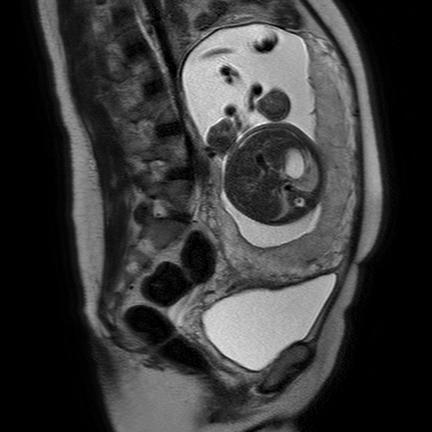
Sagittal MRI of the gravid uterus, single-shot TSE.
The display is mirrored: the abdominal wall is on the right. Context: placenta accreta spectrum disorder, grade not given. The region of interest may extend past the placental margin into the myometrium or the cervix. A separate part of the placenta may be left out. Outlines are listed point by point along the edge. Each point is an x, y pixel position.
{"placental region of interest": "outline 311,40 318,100 317,133 326,148 328,164 329,192 324,217 313,231 302,237 282,245 261,247 247,242 220,208 220,231 215,237 221,246 218,269 221,288 293,285 334,269 346,252 357,199 352,100 340,60 326,44"}
From top to bottom the region covers roughly 55% of the picture. It fills about 6% of the picture.